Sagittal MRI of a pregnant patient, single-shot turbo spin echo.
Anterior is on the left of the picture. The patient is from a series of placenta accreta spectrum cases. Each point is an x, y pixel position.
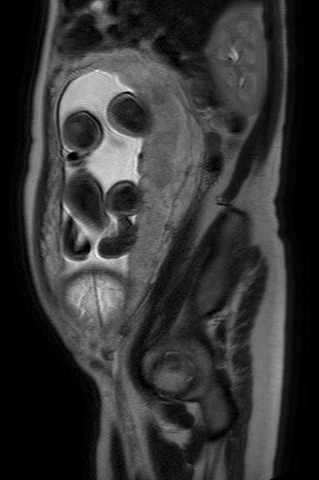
Maternal bowel: (132, 27).
Maternal kidney: (246, 33) and (229, 74).
Amniotic fluid: (112, 161).